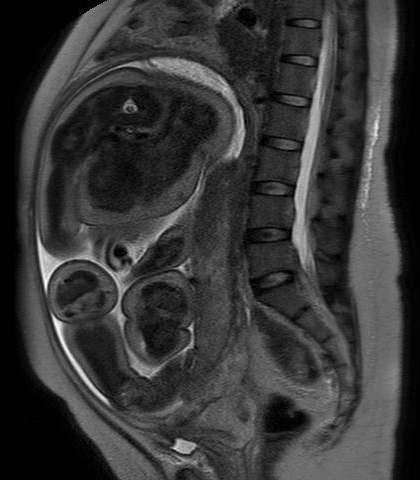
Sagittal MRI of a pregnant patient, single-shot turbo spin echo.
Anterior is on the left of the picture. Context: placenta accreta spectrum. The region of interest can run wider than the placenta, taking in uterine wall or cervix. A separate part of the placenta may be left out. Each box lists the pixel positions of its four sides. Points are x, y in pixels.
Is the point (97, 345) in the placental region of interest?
No, it is outside.
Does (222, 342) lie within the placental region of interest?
Yes, it is inside.
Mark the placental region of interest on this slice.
Placental region of interest: box left=176, top=161, right=256, bottom=447.